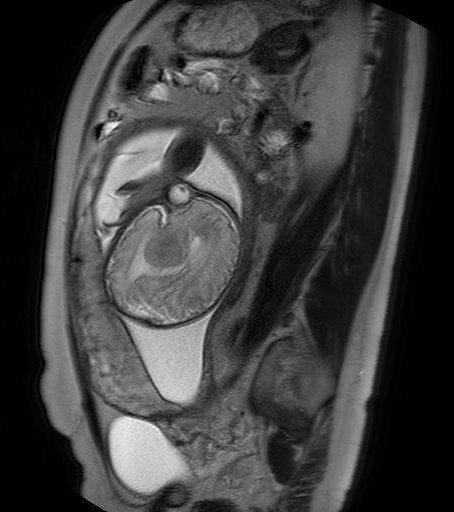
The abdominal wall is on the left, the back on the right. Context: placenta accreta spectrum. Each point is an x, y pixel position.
Placental MRI, sagittal, single-shot fast spin echo.
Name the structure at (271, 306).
Iliopsoas muscle.
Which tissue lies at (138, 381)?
Placenta.
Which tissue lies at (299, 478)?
Gluteal muscle.
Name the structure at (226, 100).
Maternal bowel.
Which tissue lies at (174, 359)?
Amniotic fluid.